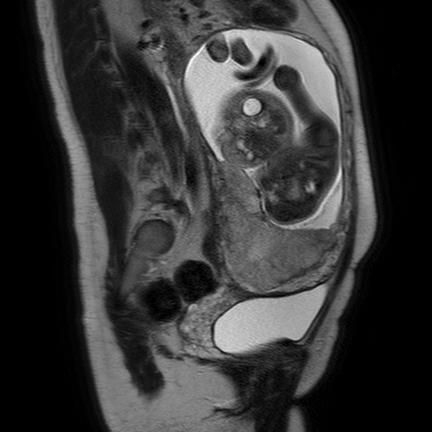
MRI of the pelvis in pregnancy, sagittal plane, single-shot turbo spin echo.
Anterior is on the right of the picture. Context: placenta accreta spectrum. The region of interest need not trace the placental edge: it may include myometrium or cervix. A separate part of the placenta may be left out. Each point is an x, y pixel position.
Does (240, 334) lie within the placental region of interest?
No.
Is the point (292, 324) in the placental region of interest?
No, it lies outside the region.
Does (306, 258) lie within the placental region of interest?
Yes, it lies within the region.